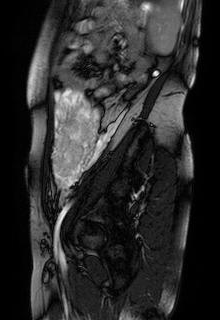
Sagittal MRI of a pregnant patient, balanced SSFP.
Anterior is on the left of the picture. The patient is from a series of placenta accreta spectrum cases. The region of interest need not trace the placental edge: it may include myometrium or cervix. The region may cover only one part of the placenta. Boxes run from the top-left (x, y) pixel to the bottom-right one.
The placental region of interest takes up about 5% of the picture's area.
Position of the placental region of interest: box (52, 94) to (97, 189).